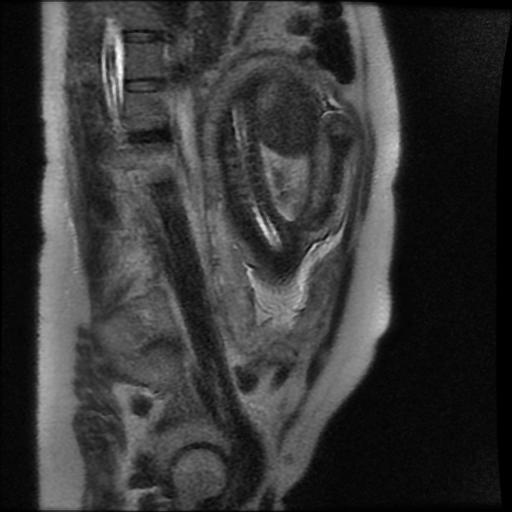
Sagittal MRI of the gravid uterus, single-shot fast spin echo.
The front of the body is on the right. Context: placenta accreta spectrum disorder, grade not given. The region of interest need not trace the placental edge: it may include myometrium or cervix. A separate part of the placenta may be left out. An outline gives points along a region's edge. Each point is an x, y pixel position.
- From top to bottom the placental region of interest covers roughly 60% of the picture.
Placental region of interest: outline 259,58 233,67 206,107 208,225 230,336 238,348 258,361 294,365 315,347 342,250 325,260 314,276 307,309 294,325 278,333 263,332 255,320 221,204 215,160 221,109 241,79 262,62.